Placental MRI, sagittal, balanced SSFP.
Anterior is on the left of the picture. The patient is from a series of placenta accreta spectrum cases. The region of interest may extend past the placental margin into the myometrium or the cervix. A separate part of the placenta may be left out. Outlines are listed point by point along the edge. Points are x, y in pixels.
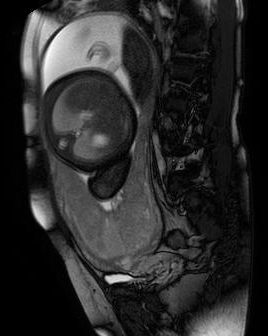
Position of the region of interest for placenta accreta: outline (151, 95) (154, 111) (148, 167) (162, 218) (160, 238) (142, 263) (120, 272) (98, 269) (80, 250) (64, 221) (53, 192) (50, 156) (77, 176) (105, 213) (117, 211) (133, 171) (144, 104).
The region takes up about 9% of the picture's area.